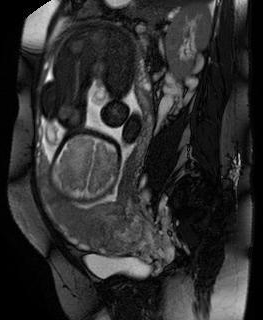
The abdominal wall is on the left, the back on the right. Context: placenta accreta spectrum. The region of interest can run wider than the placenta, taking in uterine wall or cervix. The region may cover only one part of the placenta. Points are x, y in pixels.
Placental MRI, sagittal, balanced SSFP.
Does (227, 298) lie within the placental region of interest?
No, it is outside.
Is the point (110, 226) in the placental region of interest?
Yes, it lies within the region.